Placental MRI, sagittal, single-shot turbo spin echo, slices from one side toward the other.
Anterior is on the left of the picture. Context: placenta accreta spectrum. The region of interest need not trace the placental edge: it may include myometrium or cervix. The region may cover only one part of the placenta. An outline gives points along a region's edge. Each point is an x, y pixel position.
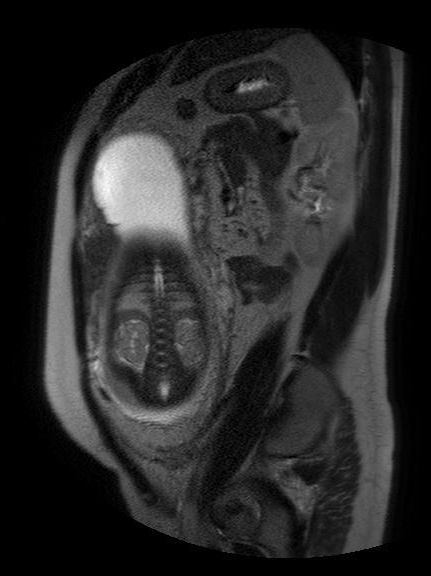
Image 1: region of interest for placenta accreta, outline 91,374 102,392 125,415 165,423 187,419 213,381 216,380 216,383 209,415 184,450 161,458 151,458 127,442 97,402.
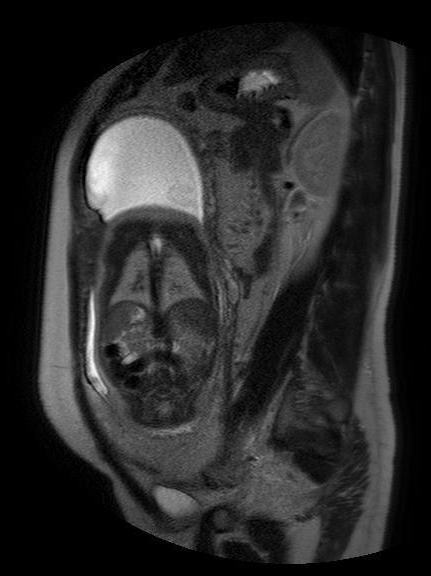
Image 2: region of interest, outline 226,368 219,446 204,470 185,482 152,473 126,456 88,407 86,380 129,428 157,438 176,435 196,427.
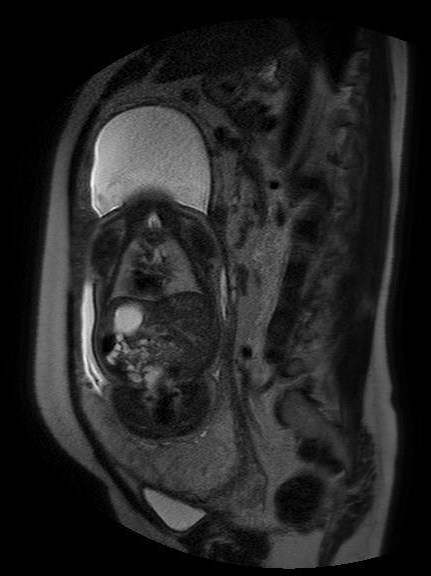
Image 3: region of interest, outline 227,362 230,391 243,417 255,468 255,482 227,502 175,498 147,486 125,471 100,442 83,410 83,381 130,443 148,450 187,444 210,424.
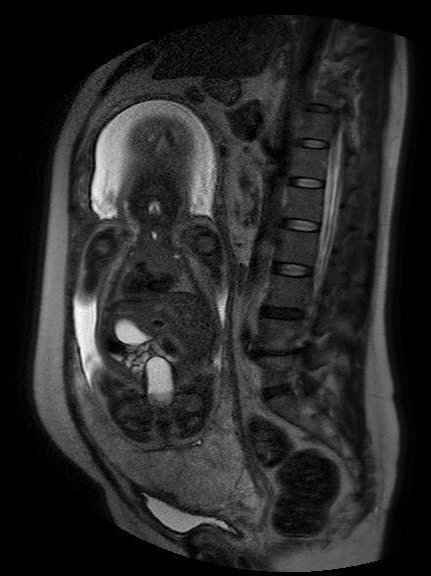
Image 4: region of interest, outline 71,336 96,412 135,447 146,449 196,446 204,440 225,393 230,361 236,421 261,490 257,523 227,522 190,511 128,478 108,460 89,436 76,405.
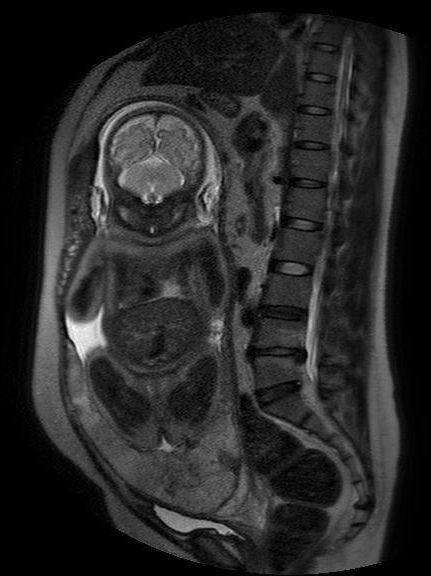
Image 5: region of interest, outline 227,326 241,442 262,501 258,517 250,523 180,511 160,504 127,482 77,419 66,380 66,339 80,360 88,404 120,441 141,451 187,448 198,437 216,404.
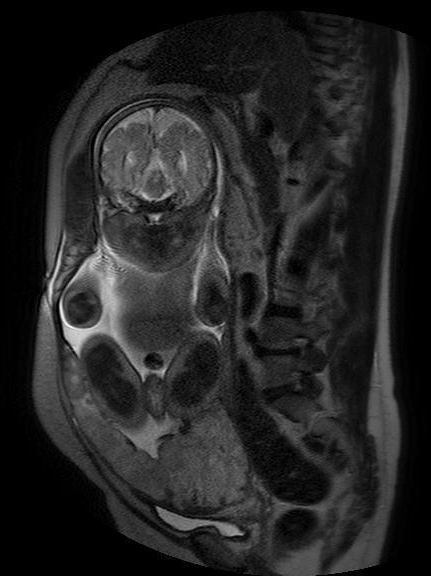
Image 6: region of interest, outline 63,343 74,353 83,387 103,421 152,458 158,458 163,442 176,439 224,399 247,477 258,483 269,502 257,523 185,514 159,505 122,479 76,424 59,373.
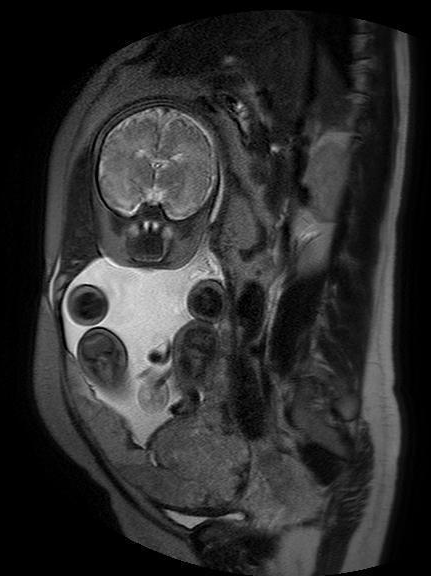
Image 7: region of interest, outline 235,328 228,393 250,453 244,494 222,509 193,511 166,504 123,478 104,458 68,388 65,350 78,361 98,403 119,416 136,445 150,449 163,425 201,411 205,389 219,363 221,342.
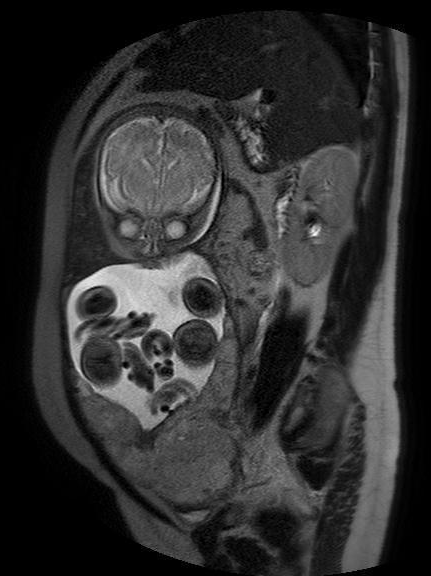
Image 8: region of interest, outline 230,318 237,335 231,409 237,443 235,478 215,505 179,508 117,464 95,432 79,395 77,376 126,408 142,428 153,429 179,405 199,398 214,372.
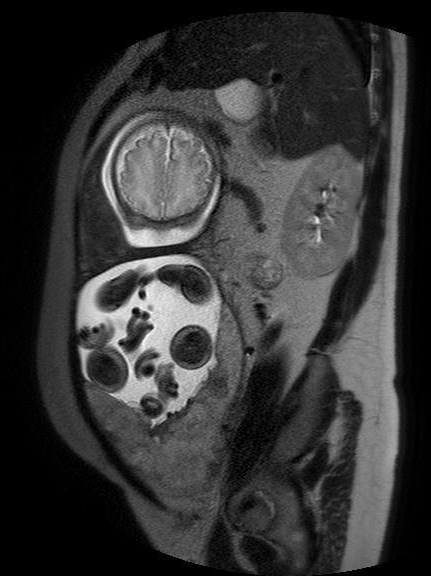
Image 9: region of interest, outline 228,305 240,337 235,396 210,479 194,498 177,498 151,485 109,445 82,381 120,401 151,430 165,433 202,396 216,372.
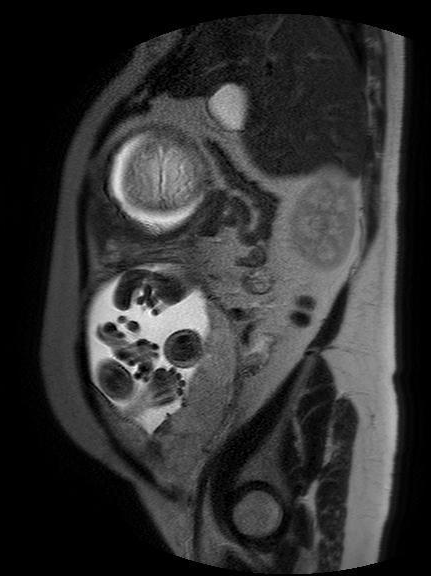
Image 10: region of interest, outline 214,298 227,313 233,336 234,399 228,419 190,481 169,483 157,479 121,446 109,429 94,382 117,415 152,436 165,418 186,405 195,375 211,352 207,342.
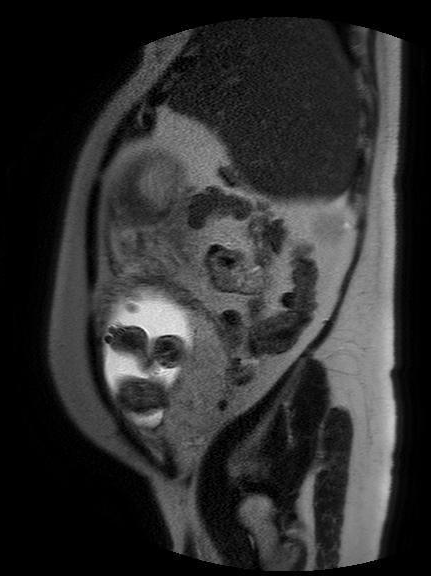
Image 11: region of interest, outline 195,304 212,319 225,352 222,394 207,435 183,445 147,434 140,426 160,425 185,370 188,311.